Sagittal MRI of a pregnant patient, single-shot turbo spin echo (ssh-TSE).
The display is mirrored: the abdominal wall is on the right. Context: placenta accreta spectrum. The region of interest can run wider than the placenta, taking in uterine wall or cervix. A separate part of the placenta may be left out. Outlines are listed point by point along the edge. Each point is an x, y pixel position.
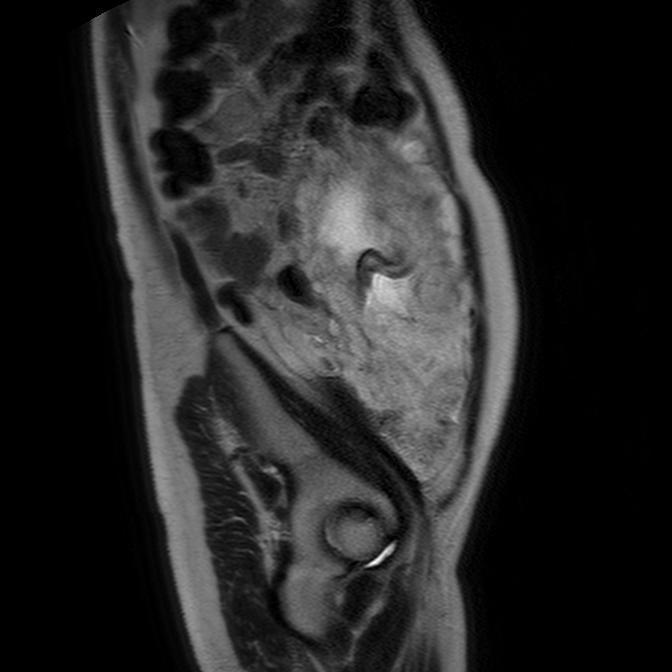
Region of interest for placenta accreta: outline 408,156 370,165 366,180 369,218 405,257 416,311 398,310 327,249 308,257 341,365 406,448 438,453 463,412 472,331 444,179.
The region takes up about 6% of the picture's area. At its thickest the region measures about 35% of its long extent.